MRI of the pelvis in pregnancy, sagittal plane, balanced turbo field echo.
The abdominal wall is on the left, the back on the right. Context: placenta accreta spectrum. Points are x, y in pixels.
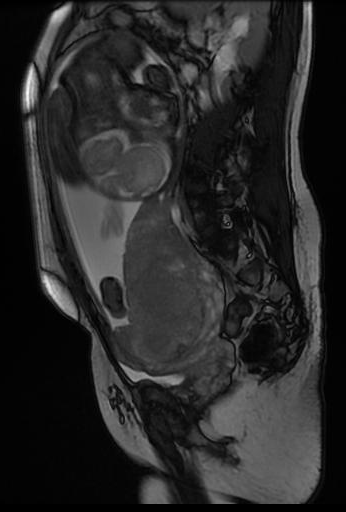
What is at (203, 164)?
Iliopsoas muscle.
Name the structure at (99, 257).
Amniotic fluid.
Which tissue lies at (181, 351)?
Placenta.
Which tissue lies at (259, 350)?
Rectum or sigmoid colon.
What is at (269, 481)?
Subcutaneous fat.